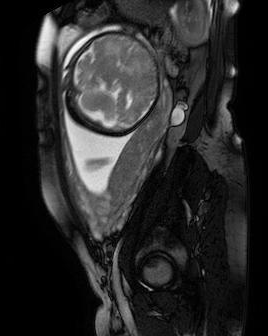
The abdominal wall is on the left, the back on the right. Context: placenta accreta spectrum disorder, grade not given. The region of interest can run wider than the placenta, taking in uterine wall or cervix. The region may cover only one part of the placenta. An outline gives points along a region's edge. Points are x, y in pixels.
Sagittal MRI of a pregnant patient, balanced steady-state free precession.
The placental region of interest spans about 40% of the picture's height. It takes up about 3% of the picture's area.
{"placental region of interest": "outline (166, 80) (172, 98) (166, 128) (131, 201) (119, 209) (107, 187) (112, 168) (125, 143) (157, 107)"}